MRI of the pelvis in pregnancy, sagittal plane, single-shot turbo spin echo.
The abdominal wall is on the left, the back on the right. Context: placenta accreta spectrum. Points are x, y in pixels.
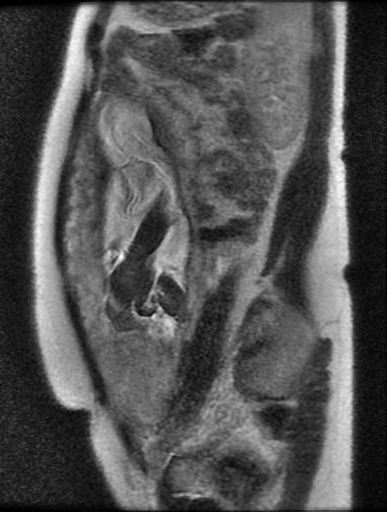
{"maternal bowel": "(242, 79) and (229, 183)", "paraspinal muscle": "(302, 196)", "fetal limb": "(149, 236)", "placenta": "(95, 250) and (136, 396)", "iliopsoas muscle": "(204, 354)", "gluteal muscle": "(312, 394) and (301, 466)"}